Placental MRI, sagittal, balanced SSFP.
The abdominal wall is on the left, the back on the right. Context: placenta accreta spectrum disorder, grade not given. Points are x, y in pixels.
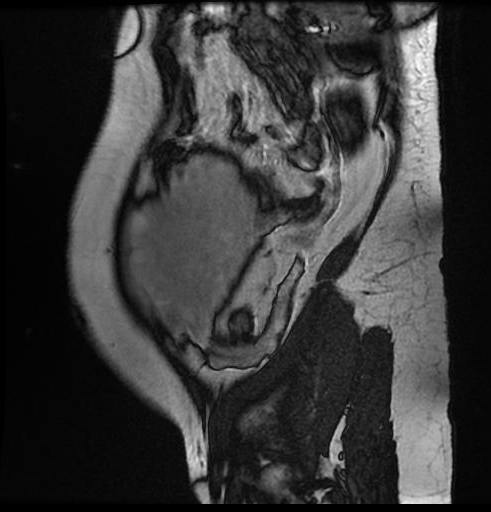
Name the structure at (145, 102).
Subcutaneous fat.
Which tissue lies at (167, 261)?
Placenta.
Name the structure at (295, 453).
Hip or thigh muscle.
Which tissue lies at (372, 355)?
Gluteal muscle.